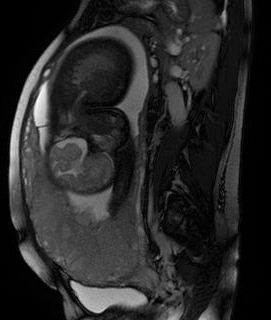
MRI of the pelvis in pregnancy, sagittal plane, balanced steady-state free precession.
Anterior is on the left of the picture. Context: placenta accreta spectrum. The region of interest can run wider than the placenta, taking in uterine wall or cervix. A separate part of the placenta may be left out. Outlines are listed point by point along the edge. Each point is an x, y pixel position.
The placenta accreta region of interest takes up about 9% of the picture's area. From top to bottom the region covers roughly 35% of the picture.
Placenta accreta region of interest: outline 37,166 76,214 87,212 99,227 109,219 115,221 131,200 138,248 135,270 124,280 110,285 80,281 43,250 28,208 28,191.